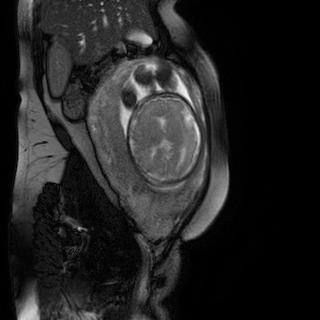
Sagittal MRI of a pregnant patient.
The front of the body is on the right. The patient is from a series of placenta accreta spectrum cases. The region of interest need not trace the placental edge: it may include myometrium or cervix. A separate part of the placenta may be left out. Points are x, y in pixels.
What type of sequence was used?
Balanced turbo field echo.
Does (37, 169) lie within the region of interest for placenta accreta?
No, it is outside.
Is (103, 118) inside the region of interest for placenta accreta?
Yes.